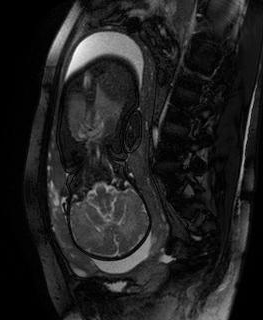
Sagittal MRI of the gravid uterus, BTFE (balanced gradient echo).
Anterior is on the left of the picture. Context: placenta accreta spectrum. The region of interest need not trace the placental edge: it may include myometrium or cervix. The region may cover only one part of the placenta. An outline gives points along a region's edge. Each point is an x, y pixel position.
Position of the placental region of interest: outline 147,52 154,63 153,99 147,158 150,178 166,220 164,239 157,257 157,263 143,273 127,278 78,277 68,264 56,240 48,212 46,187 48,149 52,142 63,170 63,185 57,197 60,213 72,244 103,273 113,275 131,272 141,265 150,254 153,216 148,200 128,163 142,143 143,116 139,98.
The region takes up about 6% of the picture's area.